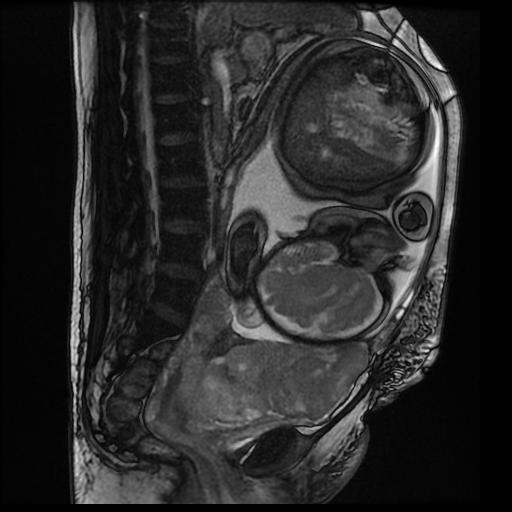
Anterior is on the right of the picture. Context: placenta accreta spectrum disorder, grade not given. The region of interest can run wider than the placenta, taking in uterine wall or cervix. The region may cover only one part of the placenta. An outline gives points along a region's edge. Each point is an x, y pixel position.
Sagittal MRI of the gravid uterus, balanced SSFP.
The region of interest for placenta accreta is at most about 50% as thick as it is long. It fills about 8% of the picture.
Region of interest for placenta accreta: outline (214, 263) (186, 336) (149, 395) (147, 427) (183, 451) (202, 454) (279, 427) (324, 421) (352, 391) (371, 352) (367, 342) (313, 346) (236, 334).